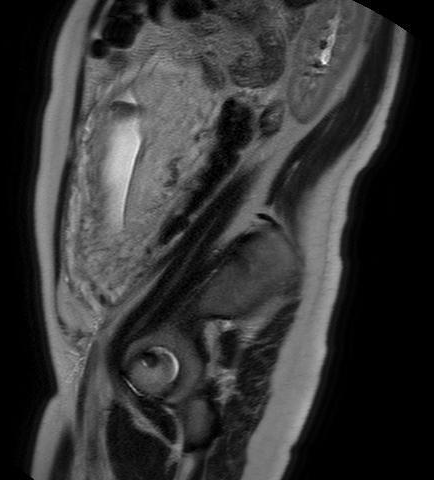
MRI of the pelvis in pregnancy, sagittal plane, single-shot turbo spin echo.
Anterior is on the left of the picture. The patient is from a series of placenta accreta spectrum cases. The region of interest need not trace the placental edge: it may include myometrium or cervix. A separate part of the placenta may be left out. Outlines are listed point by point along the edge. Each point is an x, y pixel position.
- The region of interest for placenta accreta is at most about 40% as thick as it is long.
- It fills about 6% of the picture.
Region of interest for placenta accreta: outline (171, 47) (209, 56) (218, 77) (218, 102) (167, 225) (148, 242) (137, 242) (125, 222) (144, 148) (136, 80) (149, 56).